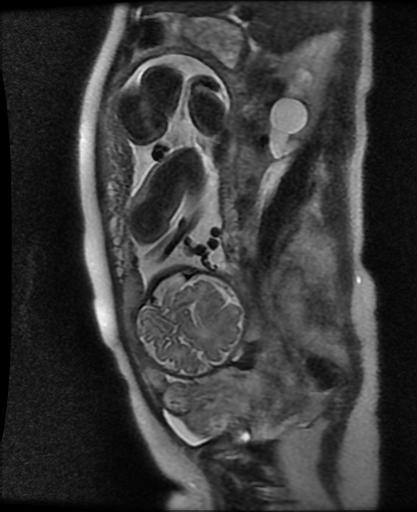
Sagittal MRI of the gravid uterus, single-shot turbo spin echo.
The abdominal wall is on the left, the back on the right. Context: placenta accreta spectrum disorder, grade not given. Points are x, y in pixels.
Position of the maternal kidney: (315, 66).
Position of the iliopsoas muscle: (281, 213).
Position of the fetal brain: (153, 330) and (223, 333).
Position of the subcutaneous fat: (356, 445).
Position of the gluteal muscle: (297, 450).